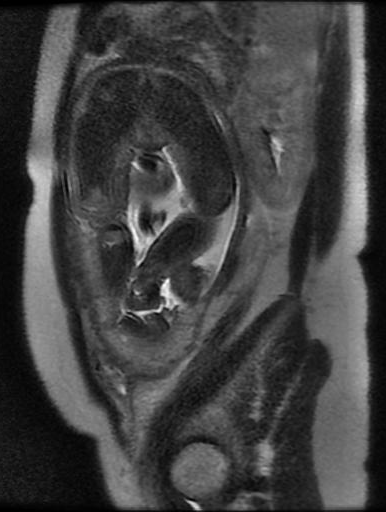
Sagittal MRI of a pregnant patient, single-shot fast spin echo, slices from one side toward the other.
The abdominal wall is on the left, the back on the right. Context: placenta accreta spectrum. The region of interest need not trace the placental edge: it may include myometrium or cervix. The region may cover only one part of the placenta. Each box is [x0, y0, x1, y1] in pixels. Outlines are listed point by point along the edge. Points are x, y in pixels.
Image 1: placenta accreta region of interest, outline 65,219 74,219 95,234 103,285 123,328 146,336 161,334 190,310 208,303 180,362 163,377 130,374 107,360 75,284 65,249.
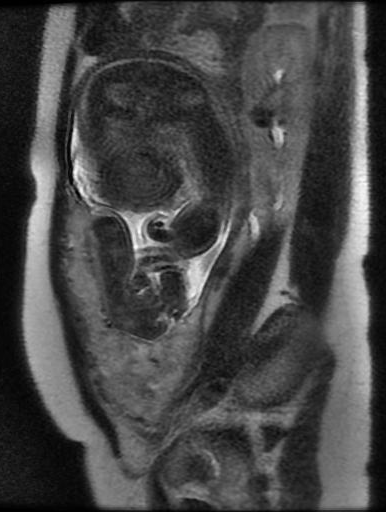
Image 2: region of interest, outline 65,193 90,225 109,323 137,338 162,338 203,299 196,350 159,423 114,416 98,387 64,275.
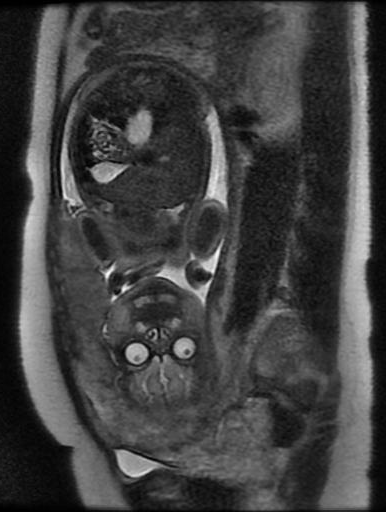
Image 3: region of interest, outline 56,205 76,224 106,288 100,341 107,378 123,406 174,419 222,386 236,388 221,417 189,446 160,454 132,450 103,424 74,364 55,299.
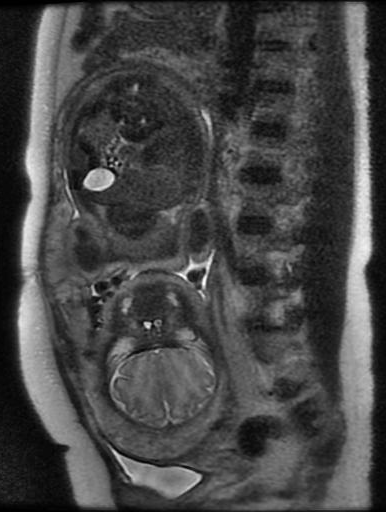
Image 4: region of interest, outline 63,189 67,211 61,230 61,251 86,297 100,392 113,409 139,430 175,432 191,424 209,408 222,389 227,372 230,390 222,434 192,459 145,460 122,452 106,438 78,386 72,367 58,344 39,255 52,206.
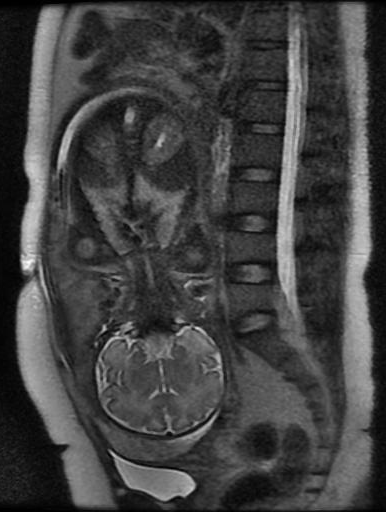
Image 5: region of interest, outline 56,175 60,230 71,261 109,289 109,317 93,351 96,405 118,431 147,441 184,444 206,437 215,428 227,451 244,463 228,474 155,466 133,459 111,450 92,423 65,357 60,306 48,271 45,231.
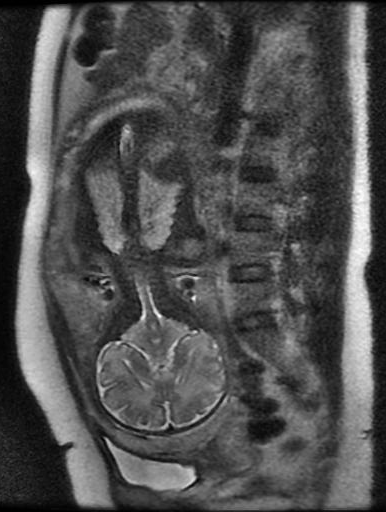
Image 6: region of interest, outline 65,146 73,162 73,180 66,203 69,241 79,274 99,299 90,363 93,385 109,423 129,435 156,442 195,431 231,407 252,467 219,470 195,461 144,455 105,433 92,413 67,331 47,283 48,248.
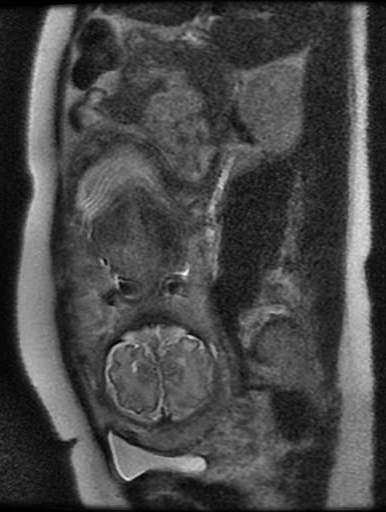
Image 7: region of interest, outline 65,222 79,226 103,264 113,293 106,327 93,362 103,403 138,428 166,431 190,425 214,408 223,405 218,422 202,446 171,448 139,443 123,436 107,423 97,408 78,360 68,324.
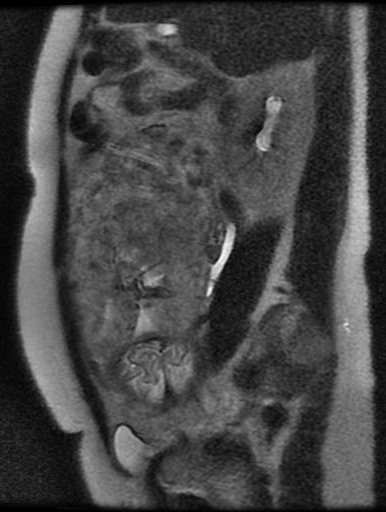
Image 8: region of interest, box [72, 130, 221, 377].
The region is largest on image 8.